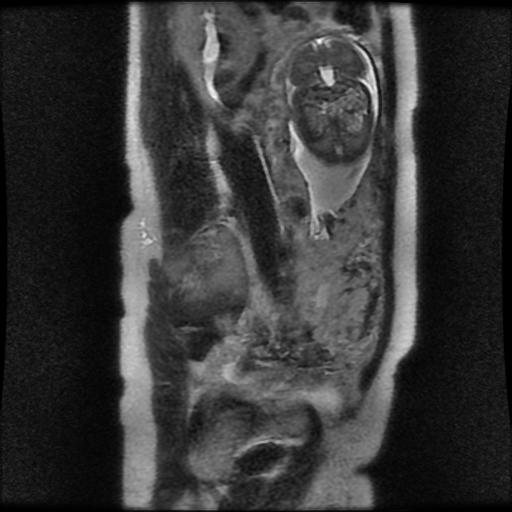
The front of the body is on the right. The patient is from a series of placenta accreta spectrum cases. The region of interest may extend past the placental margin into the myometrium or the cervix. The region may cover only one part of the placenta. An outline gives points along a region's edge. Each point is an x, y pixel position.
Sagittal MRI of the gravid uterus, single-shot fast spin echo.
The placenta accreta region of interest spans about 55% of the picture's height.
Placenta accreta region of interest: outline 278,75 268,85 262,139 284,231 291,306 330,361 347,369 372,347 386,299 372,163 329,221 329,236 313,235 308,188 289,145.